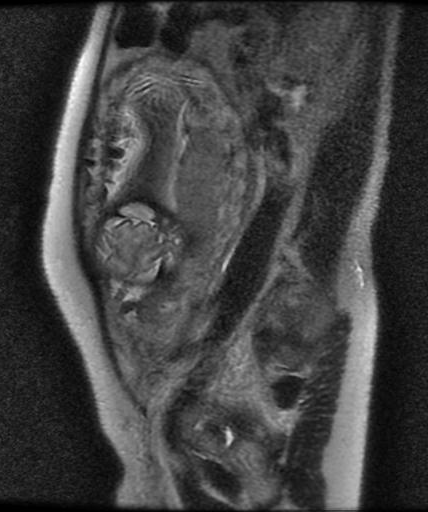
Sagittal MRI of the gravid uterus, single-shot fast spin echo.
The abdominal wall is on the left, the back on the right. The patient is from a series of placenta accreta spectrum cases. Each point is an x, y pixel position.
Position of the maternal bowel: (138, 32).
Position of the maternal kidney: (331, 87).
Position of the placenta: (212, 174).
Position of the paraspinal muscle: (337, 175).
Position of the iliopsoas muscle: (244, 278).
Position of the gluteal muscle: (298, 475).